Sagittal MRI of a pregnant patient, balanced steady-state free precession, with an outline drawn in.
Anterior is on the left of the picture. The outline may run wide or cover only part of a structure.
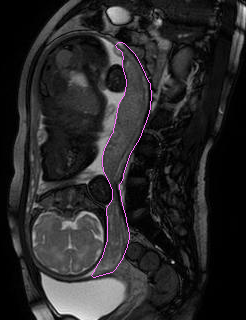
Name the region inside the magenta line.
The placental region of interest. It is at most about 10% as thick as it is long. It fills about 5% of the picture.